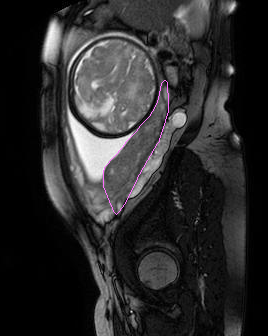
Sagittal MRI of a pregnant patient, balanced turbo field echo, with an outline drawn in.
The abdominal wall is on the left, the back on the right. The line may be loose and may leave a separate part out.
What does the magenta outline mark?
The placental region of interest. From top to bottom the region covers roughly 40% of the picture. It fills about 3% of the picture.